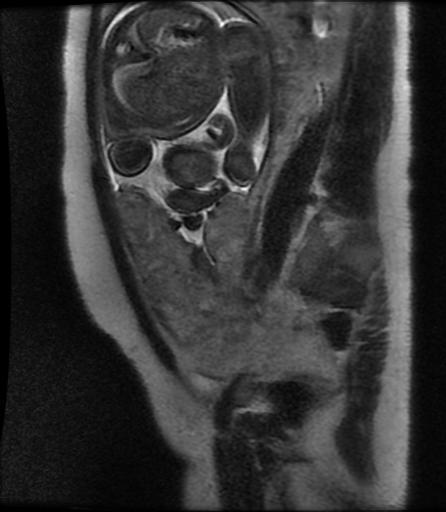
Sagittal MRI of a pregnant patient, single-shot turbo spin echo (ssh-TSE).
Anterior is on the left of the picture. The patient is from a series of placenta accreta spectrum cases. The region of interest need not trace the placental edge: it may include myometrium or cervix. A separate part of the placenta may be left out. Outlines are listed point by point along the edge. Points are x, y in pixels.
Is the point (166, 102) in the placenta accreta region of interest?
No, it lies outside the region.
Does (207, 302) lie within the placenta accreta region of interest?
Yes, it lies within the region.
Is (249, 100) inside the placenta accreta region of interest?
No.
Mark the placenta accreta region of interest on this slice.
Placenta accreta region of interest: outline (124, 189) (156, 202) (208, 264) (212, 206) (239, 192) (247, 198) (241, 279) (253, 306) (253, 329) (235, 371) (221, 376) (175, 358) (124, 244) (116, 207).